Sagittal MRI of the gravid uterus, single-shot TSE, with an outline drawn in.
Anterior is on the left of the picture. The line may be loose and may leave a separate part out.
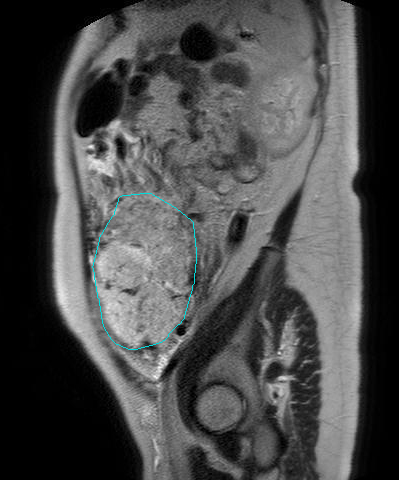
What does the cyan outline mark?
The placental region of interest. It spans about 30% of the picture's height. It fills about 6% of the picture.